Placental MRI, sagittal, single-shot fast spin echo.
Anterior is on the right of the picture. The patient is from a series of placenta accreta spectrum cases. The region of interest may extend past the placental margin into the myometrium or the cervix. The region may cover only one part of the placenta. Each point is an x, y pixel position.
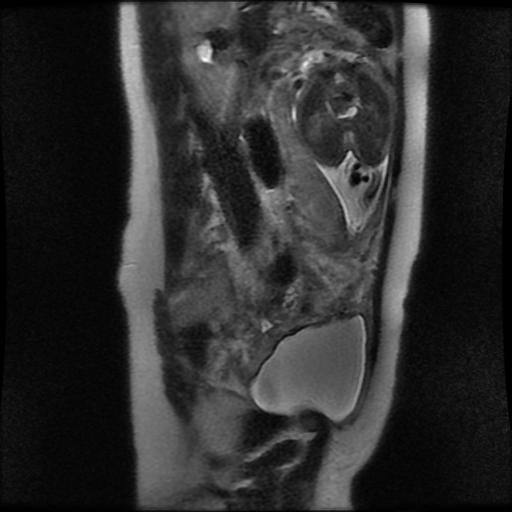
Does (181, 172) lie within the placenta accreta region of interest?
No.
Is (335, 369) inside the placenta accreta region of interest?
No, it is outside.
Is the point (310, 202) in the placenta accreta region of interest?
Yes, it lies within the region.